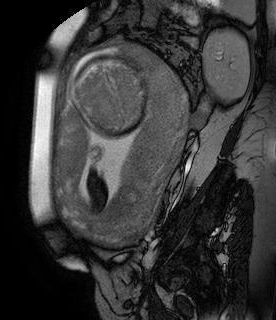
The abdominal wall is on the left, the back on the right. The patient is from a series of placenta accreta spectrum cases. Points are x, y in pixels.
Sagittal MRI of a pregnant patient, balanced steady-state free precession.
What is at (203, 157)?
Iliopsoas muscle.
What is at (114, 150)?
Amniotic fluid.
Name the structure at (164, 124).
Placenta.
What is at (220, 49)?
Maternal kidney.